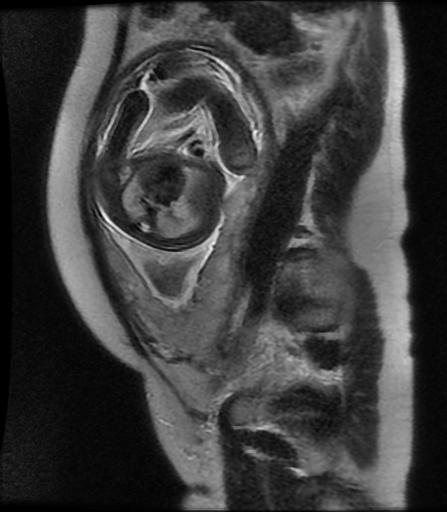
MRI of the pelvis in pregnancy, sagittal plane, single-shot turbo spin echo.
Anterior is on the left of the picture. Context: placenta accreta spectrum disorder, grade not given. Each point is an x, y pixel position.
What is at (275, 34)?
Maternal bowel.
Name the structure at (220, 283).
Placenta.
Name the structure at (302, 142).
Iliopsoas muscle.
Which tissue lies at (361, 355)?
Gluteal muscle.